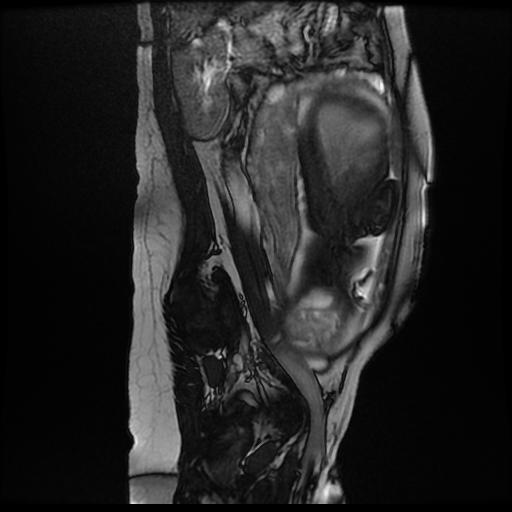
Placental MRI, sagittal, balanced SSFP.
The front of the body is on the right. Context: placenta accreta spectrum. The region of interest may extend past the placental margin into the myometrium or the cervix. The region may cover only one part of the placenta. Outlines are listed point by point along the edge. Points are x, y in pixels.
Placental region of interest: outline 282,83 272,83 259,104 246,162 279,299 283,299 300,229 293,175 294,89.
- The region fills about 3% of the picture.
- From top to bottom the region covers roughly 40% of the picture.